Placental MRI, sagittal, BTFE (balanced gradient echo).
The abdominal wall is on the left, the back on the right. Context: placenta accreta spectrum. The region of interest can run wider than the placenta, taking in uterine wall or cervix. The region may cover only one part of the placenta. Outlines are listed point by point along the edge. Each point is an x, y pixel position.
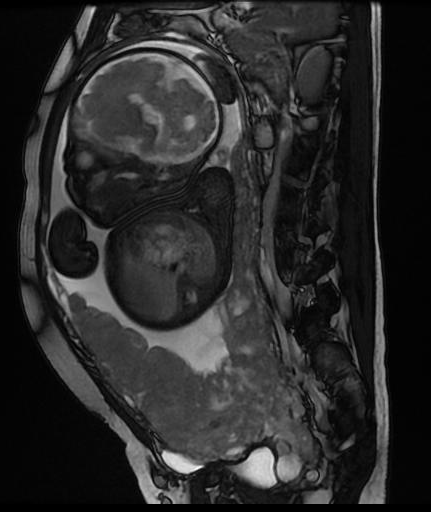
Position of the placenta accreta region of interest: outline 245,131 260,167 257,270 282,371 307,397 317,462 277,455 263,445 235,463 195,465 166,446 111,388 62,309 62,288 132,330 144,352 159,350 201,377 224,372 232,358 218,310 235,268 233,149.
The region fills about 12% of the picture. It spans about 65% of the picture's height.